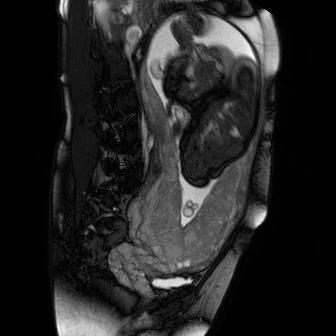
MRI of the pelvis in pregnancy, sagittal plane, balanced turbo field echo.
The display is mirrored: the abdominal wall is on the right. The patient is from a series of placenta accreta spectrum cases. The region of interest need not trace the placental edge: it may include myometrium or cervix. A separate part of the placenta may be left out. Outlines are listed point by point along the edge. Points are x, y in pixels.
The placenta accreta region of interest spans about 60% of the picture's height. It fills about 9% of the picture.
Position of the placenta accreta region of interest: outline (143, 68) (143, 102) (157, 143) (143, 184) (127, 209) (131, 238) (159, 271) (195, 273) (211, 262) (234, 228) (245, 200) (259, 133) (183, 230) (179, 227) (175, 149) (164, 110).